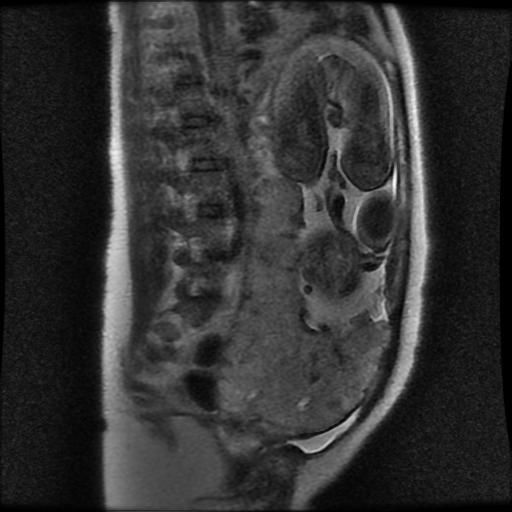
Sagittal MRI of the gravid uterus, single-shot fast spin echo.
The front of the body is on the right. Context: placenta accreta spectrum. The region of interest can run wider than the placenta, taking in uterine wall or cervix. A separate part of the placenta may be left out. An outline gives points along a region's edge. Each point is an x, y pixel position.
The placenta accreta region of interest fills about 9% of the picture.
Position of the placenta accreta region of interest: outline 273,178 254,183 244,290 220,371 221,403 230,428 298,436 341,422 363,400 389,332 386,320 324,333 304,327 292,262 300,197 293,180.